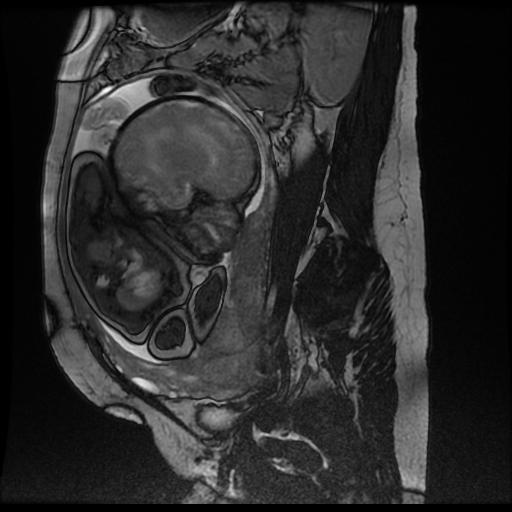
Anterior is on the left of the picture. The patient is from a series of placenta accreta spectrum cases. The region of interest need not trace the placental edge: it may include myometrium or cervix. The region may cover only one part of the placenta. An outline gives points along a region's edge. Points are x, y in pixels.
Placental MRI, sagittal, balanced turbo field echo.
Position of the region of interest for placenta accreta: outline 268,206 274,207 265,301 272,373 231,399 175,400 144,391 116,368 109,337 124,352 158,366 189,361 219,318 231,258 247,222.
The region is at most about 30% as thick as it is long. It takes up about 4% of the picture's area.